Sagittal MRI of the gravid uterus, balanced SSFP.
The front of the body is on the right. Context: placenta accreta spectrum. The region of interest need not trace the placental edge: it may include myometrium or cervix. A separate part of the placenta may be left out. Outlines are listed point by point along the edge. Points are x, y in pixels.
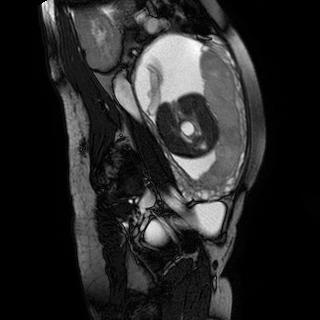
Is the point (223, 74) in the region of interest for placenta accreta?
Yes, it is inside.
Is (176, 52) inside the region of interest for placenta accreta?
No, it is outside.
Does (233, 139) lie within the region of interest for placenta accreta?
Yes, it is inside.
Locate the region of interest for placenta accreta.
Region of interest for placenta accreta: outline 221,47 202,57 202,70 207,78 205,90 219,122 217,153 213,164 204,174 192,178 179,173 178,179 196,200 217,200 229,192 236,184 247,158 248,132 241,83 232,60.